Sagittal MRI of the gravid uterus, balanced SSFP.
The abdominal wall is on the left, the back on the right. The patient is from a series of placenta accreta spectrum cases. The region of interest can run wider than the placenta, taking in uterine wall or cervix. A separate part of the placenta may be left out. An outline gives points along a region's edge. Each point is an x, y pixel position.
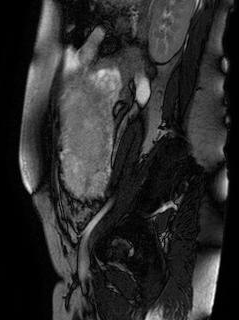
- The placental region of interest is at most about 45% as thick as it is long.
- It fills about 7% of the picture.
Placental region of interest: outline 84,81 95,84 111,106 110,175 100,198 70,193 59,170 60,103 72,84.